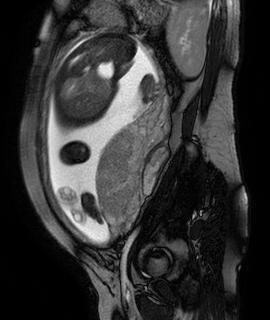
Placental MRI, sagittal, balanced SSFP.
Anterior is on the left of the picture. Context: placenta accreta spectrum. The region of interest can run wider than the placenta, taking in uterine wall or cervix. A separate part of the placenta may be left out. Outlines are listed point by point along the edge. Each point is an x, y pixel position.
{"placental region of interest": "outline (137, 126) (165, 138) (151, 149) (141, 175) (144, 200) (134, 223) (126, 234) (115, 239) (100, 206) (98, 167) (106, 145) (122, 131)"}
At its thickest the region measures about 40% of its long extent. It takes up about 5% of the picture's area.